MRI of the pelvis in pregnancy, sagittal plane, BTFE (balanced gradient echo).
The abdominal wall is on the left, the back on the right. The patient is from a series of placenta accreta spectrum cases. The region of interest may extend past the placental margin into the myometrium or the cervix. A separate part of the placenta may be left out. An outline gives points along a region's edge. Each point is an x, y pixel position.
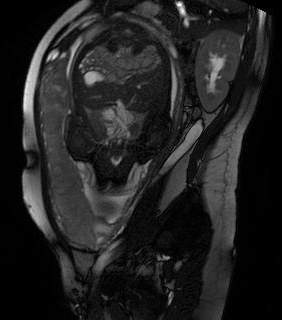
The region of interest for placenta accreta spans about 65% of the picture's height. It takes up about 6% of the picture's area.
Position of the region of interest for placenta accreta: outline 66,49 68,56 64,80 68,104 63,120 62,142 63,149 80,179 82,193 94,220 93,251 79,249 66,239 52,215 45,181 43,144 38,120 40,78 45,65.